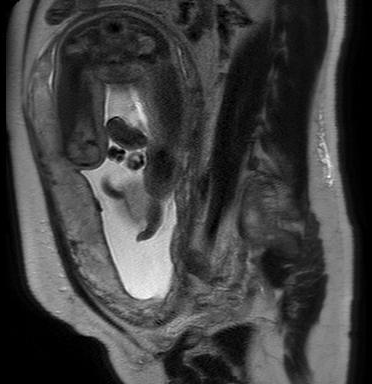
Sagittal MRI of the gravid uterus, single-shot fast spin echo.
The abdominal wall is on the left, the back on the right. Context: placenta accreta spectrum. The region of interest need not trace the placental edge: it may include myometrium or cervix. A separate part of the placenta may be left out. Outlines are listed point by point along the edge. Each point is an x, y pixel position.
{"placental region of interest": "outline 54,40 47,84 54,109 58,150 64,163 85,179 100,215 101,235 124,292 139,300 164,301 140,319 118,315 96,296 81,274 65,244 42,161 30,134 29,76 38,51 45,43"}
At its thickest the region measures about 15% of its long extent.